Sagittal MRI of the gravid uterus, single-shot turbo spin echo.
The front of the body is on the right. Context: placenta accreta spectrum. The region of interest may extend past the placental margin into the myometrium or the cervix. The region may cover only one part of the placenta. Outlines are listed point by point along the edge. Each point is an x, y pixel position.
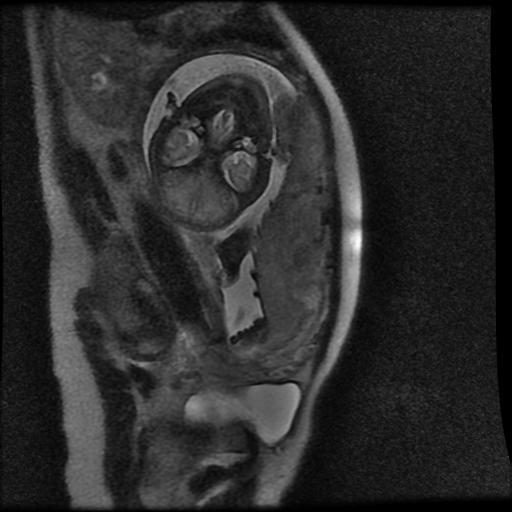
- The placental region of interest fills about 6% of the picture.
Position of the placental region of interest: outline (303, 97) (291, 124) (285, 176) (263, 219) (256, 252) (266, 323) (236, 345) (211, 345) (198, 353) (208, 369) (278, 379) (305, 361) (323, 333) (329, 290) (326, 154) (318, 120).